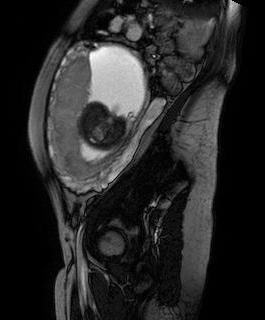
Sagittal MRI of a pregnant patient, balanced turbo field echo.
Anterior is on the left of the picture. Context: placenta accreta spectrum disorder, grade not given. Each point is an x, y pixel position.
Position of the maternal bowel: (169, 21).
Position of the paraspinal muscle: (213, 54).
Position of the amniotic fluid: (118, 82).
Position of the placenta: (70, 160) and (105, 164).
Position of the hip bone: (157, 172).